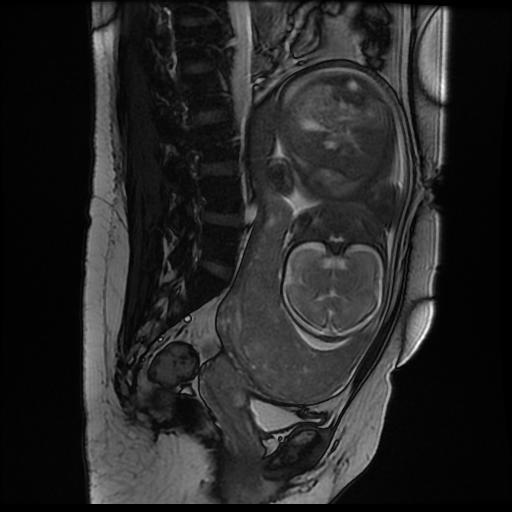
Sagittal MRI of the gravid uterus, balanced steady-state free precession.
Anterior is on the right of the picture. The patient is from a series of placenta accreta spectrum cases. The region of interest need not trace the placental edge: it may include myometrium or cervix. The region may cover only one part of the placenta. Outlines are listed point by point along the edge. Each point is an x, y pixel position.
The placental region of interest takes up about 6% of the picture's area. At its thickest the region measures about 35% of its long extent.
Position of the placental region of interest: outline (264, 192) (235, 280) (217, 308) (223, 348) (201, 366) (200, 393) (213, 406) (245, 408) (248, 389) (277, 403) (323, 401) (351, 379) (377, 328) (377, 319) (333, 351) (304, 345) (277, 299) (277, 259) (290, 206).